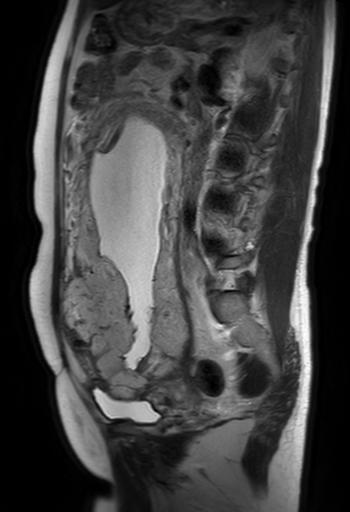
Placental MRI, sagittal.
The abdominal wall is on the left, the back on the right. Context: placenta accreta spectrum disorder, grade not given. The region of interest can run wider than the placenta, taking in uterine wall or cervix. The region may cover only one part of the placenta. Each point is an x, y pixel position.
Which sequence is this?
Single-shot fast spin echo.
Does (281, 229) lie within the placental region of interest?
No.
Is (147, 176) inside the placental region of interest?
No.
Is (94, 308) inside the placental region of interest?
Yes, it is inside.